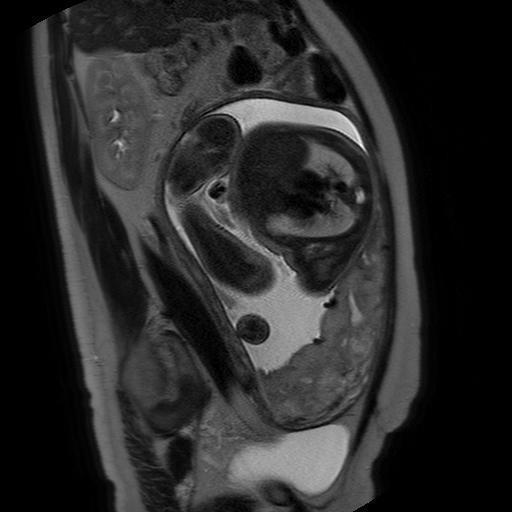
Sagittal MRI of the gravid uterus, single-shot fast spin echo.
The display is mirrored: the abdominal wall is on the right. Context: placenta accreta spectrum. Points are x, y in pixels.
Maternal bowel: (332, 88).
Fetal trunk: (273, 148).
Fetal limb: (198, 157).
Amniotic fluid: (295, 317).
Placenta: (360, 346).
Maternal bladder: (312, 462).
Gluteal muscle: (159, 482).